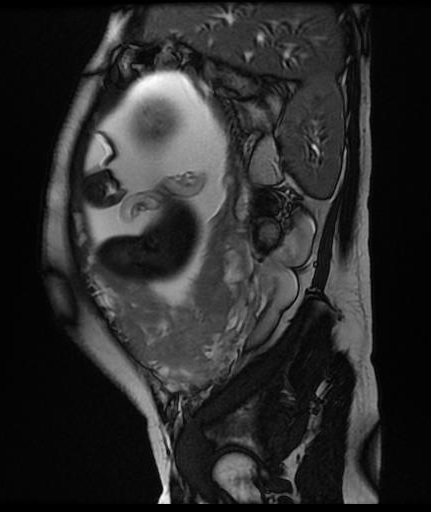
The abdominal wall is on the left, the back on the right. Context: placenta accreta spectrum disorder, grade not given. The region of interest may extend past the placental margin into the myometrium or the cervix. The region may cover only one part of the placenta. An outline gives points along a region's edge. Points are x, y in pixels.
Sagittal MRI of the gravid uterus, balanced steady-state free precession.
Placenta accreta region of interest: outline (240, 161) (251, 192) (256, 304) (231, 371) (189, 395) (142, 363) (108, 318) (92, 285) (87, 247) (97, 264) (142, 284) (159, 306) (192, 308) (222, 211) (224, 182).
- The region takes up about 7% of the picture's area.